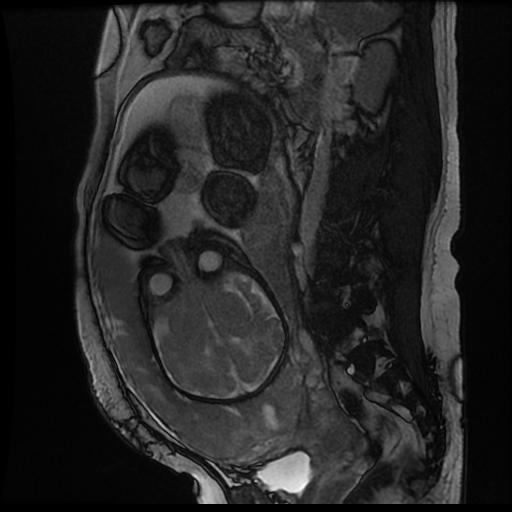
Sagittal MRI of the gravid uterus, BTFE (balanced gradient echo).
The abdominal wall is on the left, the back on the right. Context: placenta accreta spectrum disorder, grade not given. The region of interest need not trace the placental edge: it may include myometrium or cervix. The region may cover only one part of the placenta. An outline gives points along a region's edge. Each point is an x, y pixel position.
From top to bottom the region of interest for placenta accreta covers roughly 60% of the picture. It fills about 9% of the picture.
Region of interest for placenta accreta: outline 279,161 295,192 290,269 300,318 326,361 334,394 363,440 356,460 324,467 312,461 307,449 263,464 212,457 191,449 128,381 93,282 93,242 100,227 123,252 151,355 173,387 205,405 253,406 284,374 293,346 290,311 252,249 247,232 263,180 271,164.